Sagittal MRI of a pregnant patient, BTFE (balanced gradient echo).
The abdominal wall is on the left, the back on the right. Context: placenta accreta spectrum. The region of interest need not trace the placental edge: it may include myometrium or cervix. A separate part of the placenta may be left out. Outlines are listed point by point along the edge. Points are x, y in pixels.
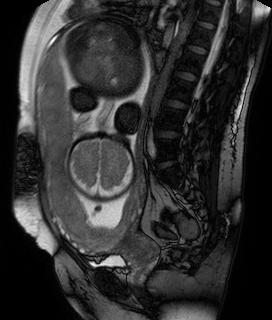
{"placenta accreta region of interest": "outline 55,34 57,65 62,71 65,88 63,107 68,112 71,124 64,163 70,188 81,207 86,224 111,230 120,224 136,178 140,152 146,189 139,229 159,249 153,268 139,270 118,253 89,256 81,252 62,235 51,215 39,143 36,102 41,58"}
The region spans about 75% of the picture's height. It takes up about 10% of the picture's area.